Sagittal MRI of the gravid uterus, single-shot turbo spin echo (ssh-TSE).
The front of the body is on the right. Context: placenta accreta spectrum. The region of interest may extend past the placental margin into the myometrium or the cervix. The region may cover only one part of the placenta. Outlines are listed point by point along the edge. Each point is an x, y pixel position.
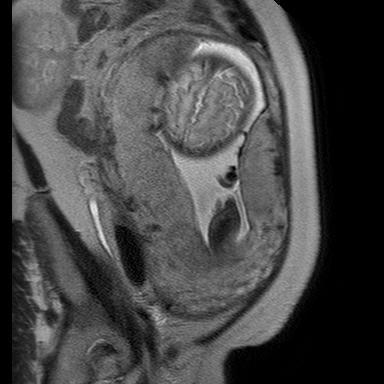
{"region of interest for placenta accreta": "outline 186,33 131,48 112,67 101,88 99,121 104,181 144,243 164,307 188,317 213,312 270,279 283,254 290,202 285,162 265,109 243,156 249,240 244,251 227,262 216,263 207,256 188,192 153,139 149,118 157,85 185,55"}
From top to bottom the region covers roughly 75% of the picture. It takes up about 17% of the picture's area.